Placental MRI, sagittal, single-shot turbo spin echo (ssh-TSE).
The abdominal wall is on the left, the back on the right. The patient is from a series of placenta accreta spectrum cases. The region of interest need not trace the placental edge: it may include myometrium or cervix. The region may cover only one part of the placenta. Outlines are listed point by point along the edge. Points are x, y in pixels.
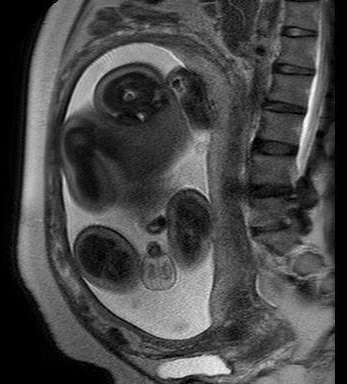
- From top to bottom the placental region of interest covers roughly 85% of the picture.
- It is at most about 20% as thick as it is long.
Position of the placental region of interest: outline 164,25 188,26 207,37 234,65 244,86 246,112 236,167 243,229 256,293 290,329 287,346 266,355 241,359 226,354 216,341 210,299 216,277 217,214 208,169 213,109 205,78 173,53.